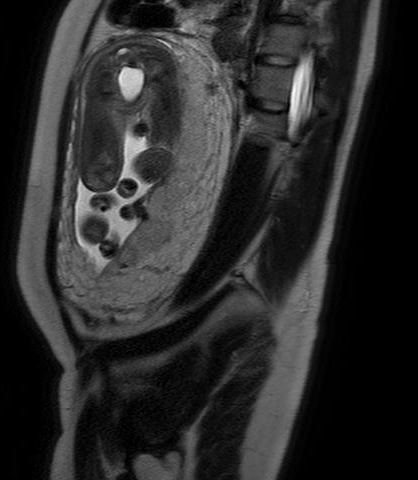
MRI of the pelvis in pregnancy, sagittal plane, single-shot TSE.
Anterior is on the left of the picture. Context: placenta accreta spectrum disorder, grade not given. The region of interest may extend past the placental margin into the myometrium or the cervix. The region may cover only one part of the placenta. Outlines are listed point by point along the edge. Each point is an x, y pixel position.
Placental region of interest: outline (181, 35) (202, 40) (219, 64) (229, 97) (231, 132) (215, 211) (177, 292) (158, 311) (134, 323) (94, 319) (89, 307) (100, 280) (145, 221) (152, 192) (179, 165).
At its thickest the region measures about 25% of its long extent.